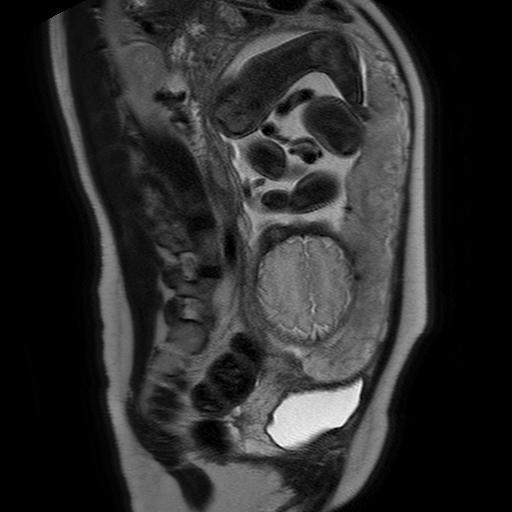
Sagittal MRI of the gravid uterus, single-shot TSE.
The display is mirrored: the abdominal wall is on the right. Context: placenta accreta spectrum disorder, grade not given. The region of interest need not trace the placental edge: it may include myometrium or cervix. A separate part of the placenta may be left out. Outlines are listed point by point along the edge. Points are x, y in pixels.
- The placenta accreta region of interest fills about 6% of the picture.
Position of the placenta accreta region of interest: outline 366,54 371,112 361,157 350,173 341,232 353,248 362,292 335,337 301,358 304,371 326,386 363,369 385,337 411,138 408,101 388,62.